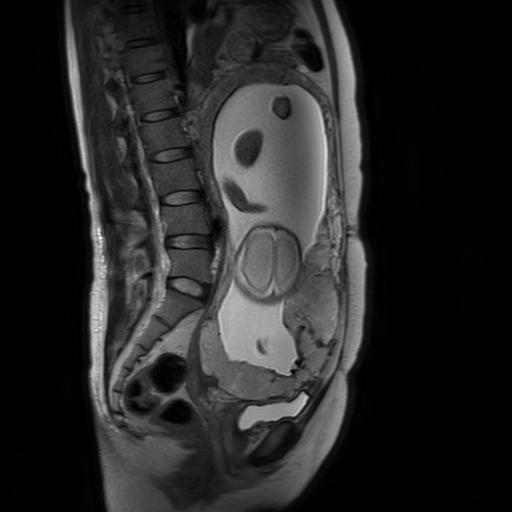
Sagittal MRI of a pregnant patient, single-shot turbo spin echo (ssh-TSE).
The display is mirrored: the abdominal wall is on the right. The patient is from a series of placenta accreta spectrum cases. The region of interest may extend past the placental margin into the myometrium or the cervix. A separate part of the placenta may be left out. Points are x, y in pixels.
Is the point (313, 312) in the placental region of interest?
Yes, it lies within the region.
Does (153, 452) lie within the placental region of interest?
No.